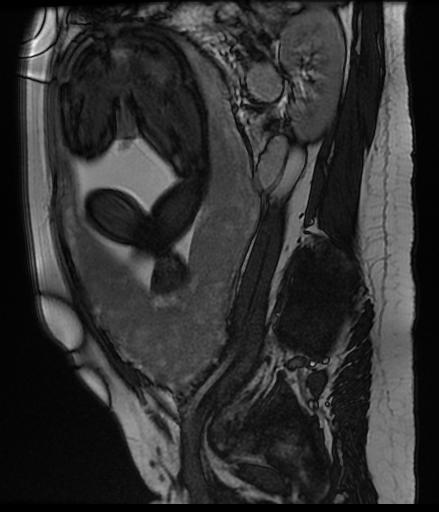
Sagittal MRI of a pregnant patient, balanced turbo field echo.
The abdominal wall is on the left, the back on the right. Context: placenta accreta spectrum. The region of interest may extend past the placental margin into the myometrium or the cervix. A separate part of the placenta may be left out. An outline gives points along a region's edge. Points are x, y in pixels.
The region of interest for placenta accreta spans about 70% of the picture's height.
Region of interest for placenta accreta: outline 185,37 226,87 262,207 242,259 227,339 196,383 177,392 144,379 108,337 69,260 62,214 120,263 148,305 166,308 183,300 213,173 210,114.